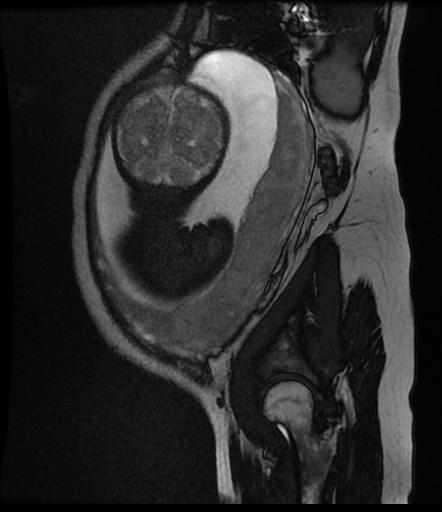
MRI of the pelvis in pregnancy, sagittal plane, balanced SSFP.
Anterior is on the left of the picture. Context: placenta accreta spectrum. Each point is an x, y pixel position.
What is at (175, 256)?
Fetal trunk.
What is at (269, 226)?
Placenta.
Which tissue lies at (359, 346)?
Gluteal muscle.
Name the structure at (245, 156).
Amniotic fluid.
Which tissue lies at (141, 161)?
Fetal brain.